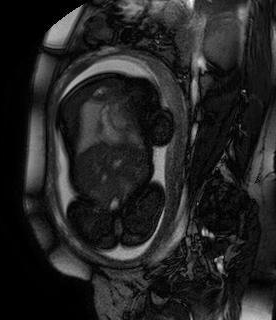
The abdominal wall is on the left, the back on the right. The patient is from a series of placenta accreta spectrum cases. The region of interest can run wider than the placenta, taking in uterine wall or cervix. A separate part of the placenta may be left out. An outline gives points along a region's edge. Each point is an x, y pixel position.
Sagittal MRI of a pregnant patient, balanced SSFP.
The placenta accreta region of interest takes up about 3% of the picture's area. At its thickest the region measures about 10% of its long extent.
Position of the placenta accreta region of interest: outline (146, 51) (154, 53) (174, 74) (183, 92) (187, 134) (187, 145) (173, 222) (165, 242) (155, 254) (148, 258) (159, 236) (164, 218) (168, 151) (175, 135) (177, 121) (154, 73) (135, 54).